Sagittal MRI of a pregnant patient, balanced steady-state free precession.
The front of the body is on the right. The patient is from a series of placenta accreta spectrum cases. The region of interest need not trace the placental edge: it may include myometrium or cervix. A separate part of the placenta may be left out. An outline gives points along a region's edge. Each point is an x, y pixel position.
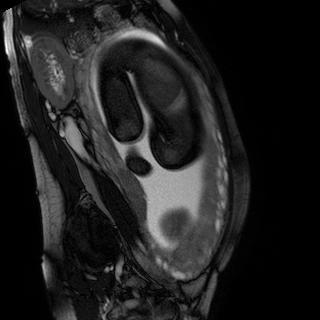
{"region of interest for placenta accreta": "outline 209,115 211,130 206,144 207,168 201,214 183,241 171,250 158,247 150,237 145,225 141,187 113,148 104,127 100,123 93,133 99,165 110,174 137,213 142,245 160,269 181,280 193,280 205,270 215,255 225,229 230,167"}
From top to bottom the region covers roughly 50% of the picture.